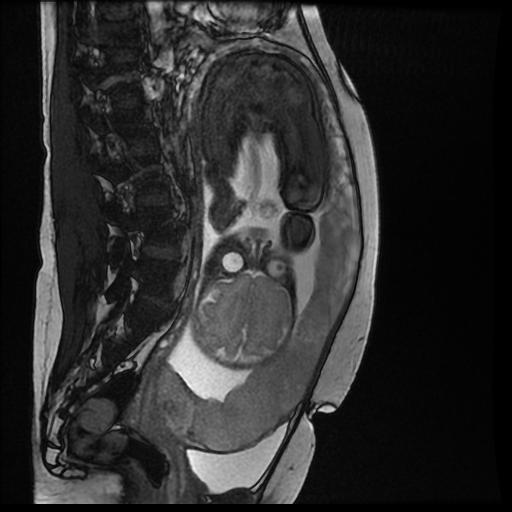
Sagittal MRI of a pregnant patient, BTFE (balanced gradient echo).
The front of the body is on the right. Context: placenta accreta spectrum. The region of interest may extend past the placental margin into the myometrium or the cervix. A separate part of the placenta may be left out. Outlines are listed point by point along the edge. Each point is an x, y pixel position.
Position of the region of interest for placenta accreta: outline 326,217 320,220 323,241 313,292 278,358 258,367 240,387 231,388 223,405 199,400 151,358 144,364 142,388 126,410 128,424 158,445 231,451 269,434 299,405 360,260 355,229 344,220.
From top to bottom the region covers roughly 45% of the picture. It takes up about 6% of the picture's area.